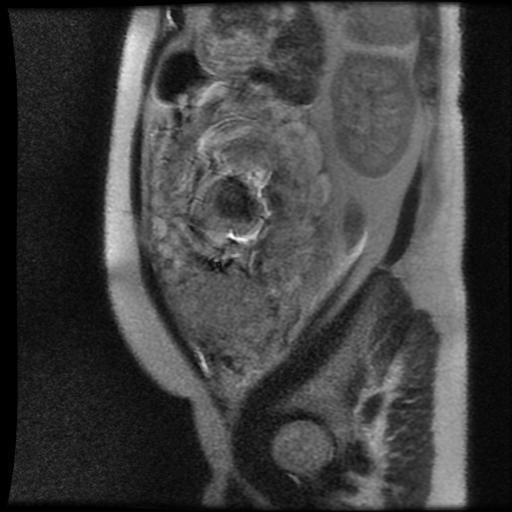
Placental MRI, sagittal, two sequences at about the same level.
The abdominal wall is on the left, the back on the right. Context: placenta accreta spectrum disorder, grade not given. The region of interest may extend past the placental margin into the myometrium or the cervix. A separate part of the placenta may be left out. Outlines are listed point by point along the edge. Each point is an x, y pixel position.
Image 1, single-shot turbo spin echo (ssh-TSE): region of interest for placenta accreta, outline (297, 176) (320, 176) (327, 201) (303, 295) (277, 356) (245, 375) (196, 346) (168, 291) (172, 271) (224, 277) (233, 269) (256, 282) (273, 225) (266, 192) (275, 177).
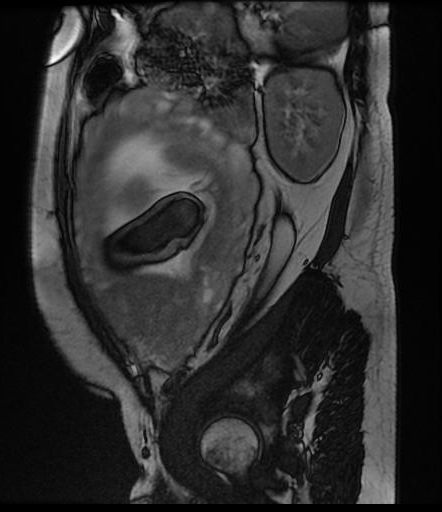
Image 2, balanced turbo field echo: region of interest, outline (229, 156) (248, 162) (258, 177) (239, 277) (178, 366) (156, 363) (125, 338) (102, 289) (122, 278) (152, 275) (187, 282) (218, 224).